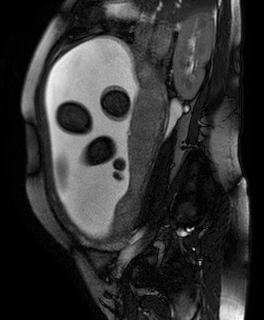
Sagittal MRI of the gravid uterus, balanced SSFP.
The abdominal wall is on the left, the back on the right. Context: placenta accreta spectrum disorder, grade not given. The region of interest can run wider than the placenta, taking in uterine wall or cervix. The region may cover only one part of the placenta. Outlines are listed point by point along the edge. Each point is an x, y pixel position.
Position of the placental region of interest: outline (134, 46) (144, 52) (161, 75) (168, 115) (126, 246) (102, 249) (111, 240) (118, 204) (130, 190) (130, 128) (141, 89).
- From top to bottom the region covers roughly 65% of the picture.